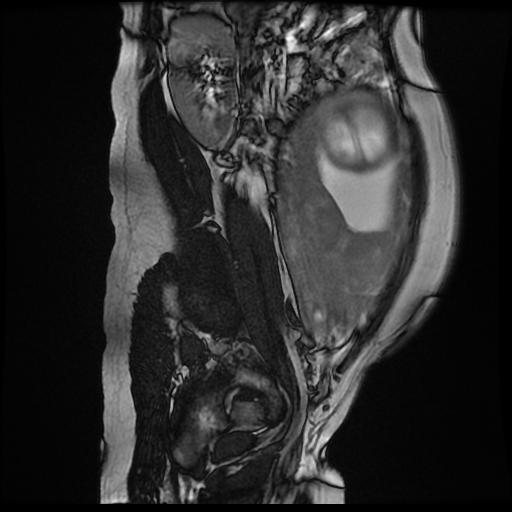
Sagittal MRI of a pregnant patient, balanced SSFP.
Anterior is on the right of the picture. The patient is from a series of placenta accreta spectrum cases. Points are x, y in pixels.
Position of the maternal kidney: (216, 134).
Position of the paraspinal muscle: (166, 142).
Position of the placenta: (299, 175).
Position of the amniotic fluid: (363, 198).
Position of the iliopsoas muscle: (234, 317).
Position of the gluteal muscle: (151, 365).
Position of the hip or thigh muscle: (253, 478).